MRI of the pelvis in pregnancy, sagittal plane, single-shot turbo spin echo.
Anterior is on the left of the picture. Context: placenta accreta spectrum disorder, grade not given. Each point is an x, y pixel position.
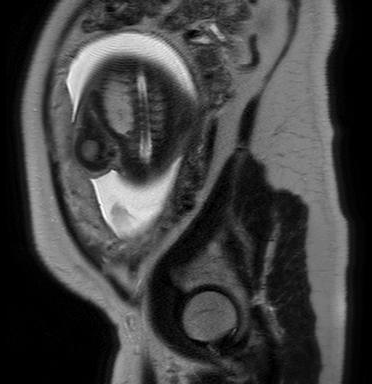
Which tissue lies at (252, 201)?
Gluteal muscle.
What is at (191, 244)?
Iliopsoas muscle.
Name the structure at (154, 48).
Amniotic fluid.
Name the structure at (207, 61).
Maternal bowel.
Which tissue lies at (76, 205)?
Placenta.